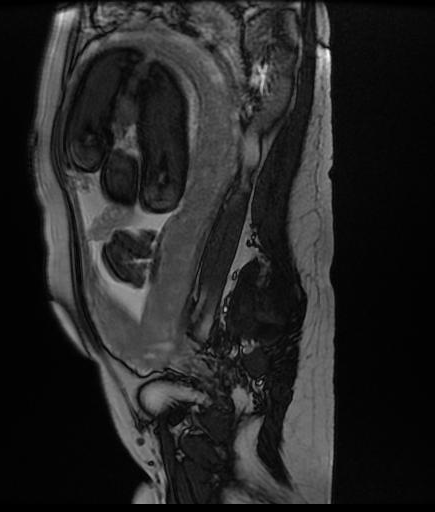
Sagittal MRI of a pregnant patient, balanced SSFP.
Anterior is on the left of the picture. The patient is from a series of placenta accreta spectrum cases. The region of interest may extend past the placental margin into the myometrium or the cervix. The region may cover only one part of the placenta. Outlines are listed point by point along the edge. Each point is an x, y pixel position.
The region of interest for placenta accreta spans about 70% of the picture's height. It fills about 8% of the picture.
{"region of interest for placenta accreta": "outline 149,27 198,37 219,60 231,81 240,132 240,165 203,246 177,350 160,370 142,375 108,352 97,335 84,287 84,267 86,257 93,281 139,327 166,255 166,237 185,208 195,174 197,84 173,60 116,36 125,30"}